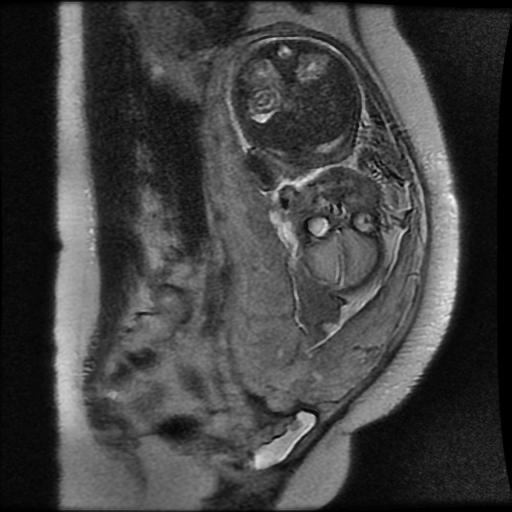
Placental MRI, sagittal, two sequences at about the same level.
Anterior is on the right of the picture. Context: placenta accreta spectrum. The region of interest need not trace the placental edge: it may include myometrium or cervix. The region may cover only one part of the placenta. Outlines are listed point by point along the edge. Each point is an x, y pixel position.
Image 1, single-shot turbo spin echo (ssh-TSE): placental region of interest, outline (216, 52) (209, 88) (208, 135) (210, 177) (228, 264) (219, 321) (221, 368) (237, 439) (254, 452) (284, 428) (297, 425) (294, 416) (302, 404) (337, 397) (375, 366) (415, 289) (422, 262) (421, 215) (411, 191) (409, 225) (397, 266) (376, 301) (330, 343) (315, 352) (305, 348) (293, 316) (282, 251) (262, 200) (242, 168) (224, 113).
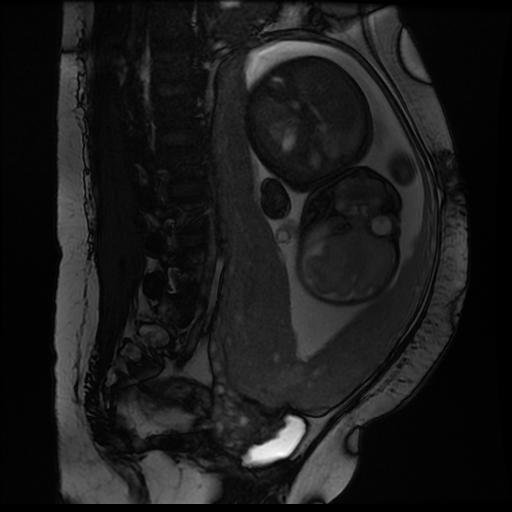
Image 2, BTFE (balanced gradient echo): region of interest, outline (240, 50) (224, 55) (212, 114) (210, 153) (220, 185) (224, 260) (210, 336) (213, 396) (207, 415) (223, 447) (238, 451) (277, 435) (285, 413) (323, 413) (353, 390) (409, 326) (438, 250) (429, 197) (417, 250) (395, 283) (308, 363) (290, 358) (280, 256) (248, 191).